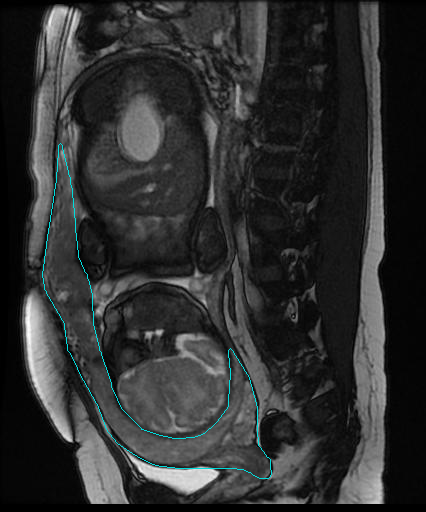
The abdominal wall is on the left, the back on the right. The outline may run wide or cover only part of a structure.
Sagittal MRI of a pregnant patient, balanced steady-state free precession, with an outline drawn in.
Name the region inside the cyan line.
The region of interest for placenta accreta. It spans about 65% of the picture's height.